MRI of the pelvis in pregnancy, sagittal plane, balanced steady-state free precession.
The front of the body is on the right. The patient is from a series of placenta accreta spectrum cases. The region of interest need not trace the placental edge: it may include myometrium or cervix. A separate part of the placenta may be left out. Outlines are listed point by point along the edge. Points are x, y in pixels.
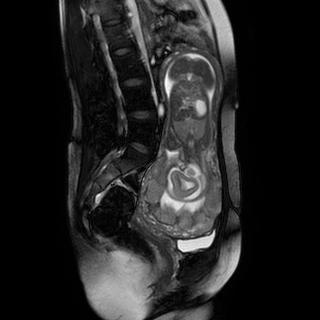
Position of the region of interest for placenta accreta: outline (212, 147) (206, 156) (209, 188) (203, 205) (195, 213) (190, 210) (182, 210) (176, 214) (166, 204) (160, 206) (158, 200) (164, 191) (165, 168) (165, 154) (161, 152) (144, 173) (139, 200) (132, 218) (134, 225) (141, 232) (166, 240) (185, 239) (210, 233) (215, 216) (221, 209) (221, 178) (217, 156).
- The region spans about 30% of the picture's height.
- It fills about 4% of the picture.